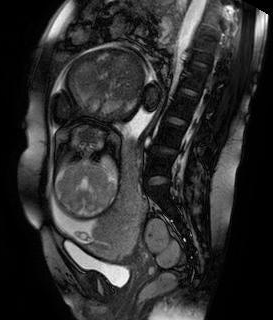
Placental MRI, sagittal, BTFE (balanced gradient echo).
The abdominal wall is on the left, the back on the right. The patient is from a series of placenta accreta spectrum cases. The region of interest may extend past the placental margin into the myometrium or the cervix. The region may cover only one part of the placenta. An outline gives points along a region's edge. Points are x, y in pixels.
- The placental region of interest takes up about 5% of the picture's area.
- It spans about 45% of the picture's height.
Placental region of interest: outline 129,137 142,140 140,188 149,210 142,239 154,264 154,272 146,277 136,277 128,266 103,260 79,244 93,242 96,223 117,203 123,148.